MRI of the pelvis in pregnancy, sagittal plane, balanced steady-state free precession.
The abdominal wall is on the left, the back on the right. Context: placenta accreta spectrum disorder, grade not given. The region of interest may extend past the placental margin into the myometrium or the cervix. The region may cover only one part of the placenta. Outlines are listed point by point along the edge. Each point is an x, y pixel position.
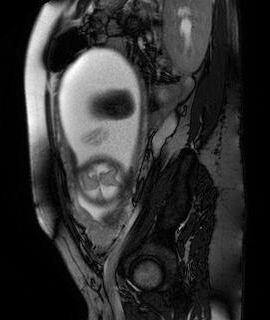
The placenta accreta region of interest fills about 1% of the picture. At its thickest the region measures about 40% of its long extent.
Position of the placenta accreta region of interest: outline (126, 202) (127, 212) (122, 226) (113, 240) (102, 246) (91, 239) (86, 234) (83, 226) (74, 220) (71, 205) (79, 207) (102, 224) (115, 213) (122, 203).